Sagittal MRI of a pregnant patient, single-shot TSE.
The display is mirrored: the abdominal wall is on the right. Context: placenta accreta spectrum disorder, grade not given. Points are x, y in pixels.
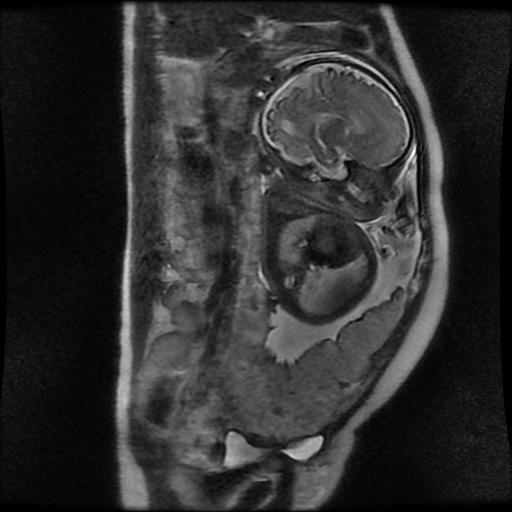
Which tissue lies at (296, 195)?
Fetal face or neck.
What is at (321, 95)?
Fetal brain.
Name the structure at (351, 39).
Maternal bowel.
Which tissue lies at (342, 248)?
Fetal trunk.
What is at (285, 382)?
Placenta.